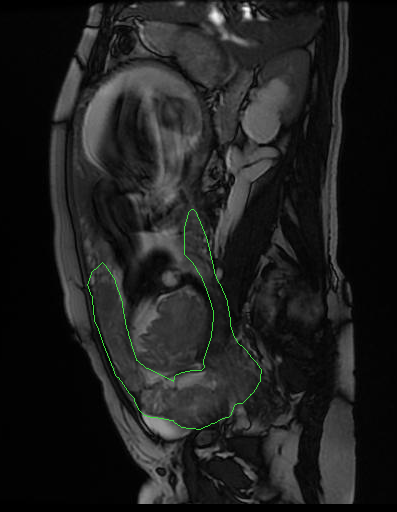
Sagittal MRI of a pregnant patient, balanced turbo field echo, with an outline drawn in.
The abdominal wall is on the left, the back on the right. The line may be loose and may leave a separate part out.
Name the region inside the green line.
The placenta accreta region of interest. It spans about 40% of the picture's height.